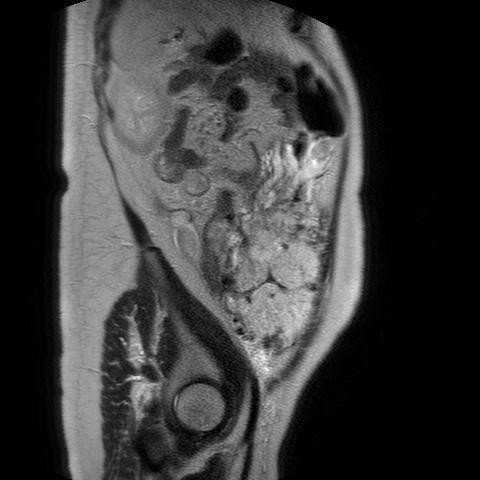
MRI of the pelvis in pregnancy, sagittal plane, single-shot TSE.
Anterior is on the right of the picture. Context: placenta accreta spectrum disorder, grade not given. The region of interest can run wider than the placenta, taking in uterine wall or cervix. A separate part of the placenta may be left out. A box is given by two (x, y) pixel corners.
{"placenta accreta region of interest": "box (226, 223)-(316, 347)"}
The region is at most about 70% as thick as it is long. From top to bottom the region covers roughly 25% of the picture.